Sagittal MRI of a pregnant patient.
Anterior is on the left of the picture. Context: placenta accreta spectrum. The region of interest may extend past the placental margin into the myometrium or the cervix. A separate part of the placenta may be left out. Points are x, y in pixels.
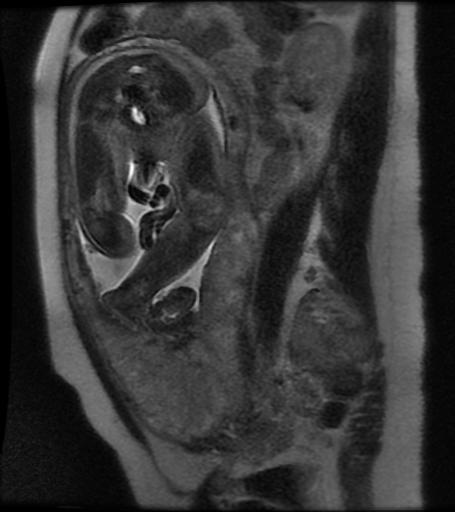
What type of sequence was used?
Single-shot turbo spin echo.
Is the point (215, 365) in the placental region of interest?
Yes, it lies within the region.
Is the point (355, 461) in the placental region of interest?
No, it is outside.